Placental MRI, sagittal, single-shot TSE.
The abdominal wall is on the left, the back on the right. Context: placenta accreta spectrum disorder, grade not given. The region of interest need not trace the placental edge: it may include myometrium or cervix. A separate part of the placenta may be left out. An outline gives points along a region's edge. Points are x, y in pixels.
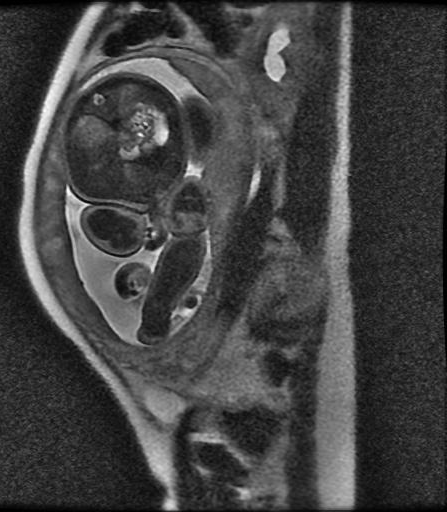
Position of the placental region of interest: outline 173,45 207,55 230,78 245,111 255,157 222,277 210,353 201,368 184,375 152,372 125,362 93,336 48,280 39,253 37,217 41,163 50,134 63,182 75,269 107,327 131,346 160,346 177,339 190,324 212,281 211,208 204,172 226,133 226,122 219,106 183,74.
- The region spans about 65% of the picture's height.
- It takes up about 7% of the picture's area.